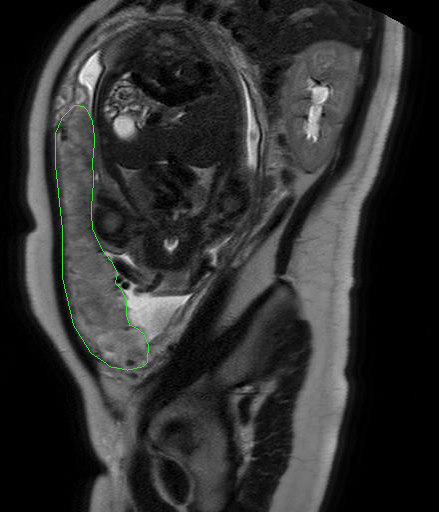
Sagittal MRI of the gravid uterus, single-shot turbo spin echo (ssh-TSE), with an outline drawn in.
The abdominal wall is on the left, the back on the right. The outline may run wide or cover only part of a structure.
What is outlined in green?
The placental region of interest. It takes up about 5% of the picture's area.